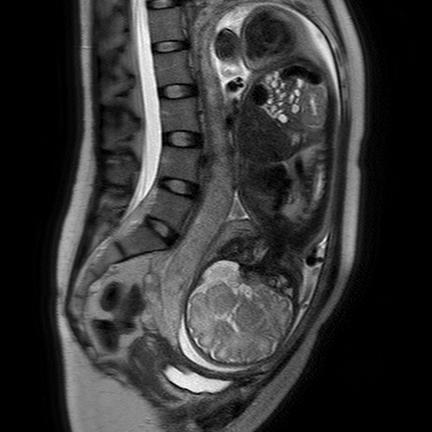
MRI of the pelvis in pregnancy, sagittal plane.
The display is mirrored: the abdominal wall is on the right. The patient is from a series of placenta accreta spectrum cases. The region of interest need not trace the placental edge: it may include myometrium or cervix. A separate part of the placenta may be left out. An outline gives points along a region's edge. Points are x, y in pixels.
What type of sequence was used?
Single-shot turbo spin echo.
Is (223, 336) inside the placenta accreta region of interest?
No.
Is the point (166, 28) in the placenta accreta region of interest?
No, it lies outside the region.
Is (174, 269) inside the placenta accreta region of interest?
Yes, it is inside.
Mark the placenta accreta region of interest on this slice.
Placenta accreta region of interest: outline 202,27 198,56 206,152 200,202 174,248 157,255 143,278 147,300 145,328 158,333 170,350 184,358 177,347 179,311 193,268 231,204 234,184 219,90 206,56.